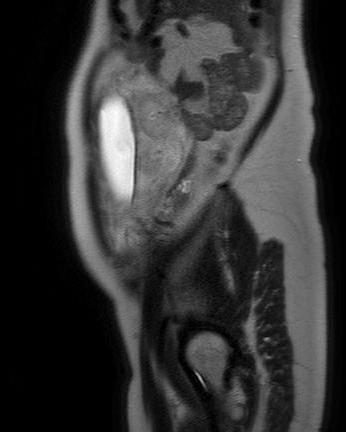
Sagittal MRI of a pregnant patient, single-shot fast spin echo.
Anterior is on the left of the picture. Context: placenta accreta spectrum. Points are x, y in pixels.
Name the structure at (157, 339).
Hip or thigh muscle.
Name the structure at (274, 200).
Subcutaneous fat.
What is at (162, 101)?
Placenta.
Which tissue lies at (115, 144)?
Amniotic fluid.
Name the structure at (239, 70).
Maternal bowel.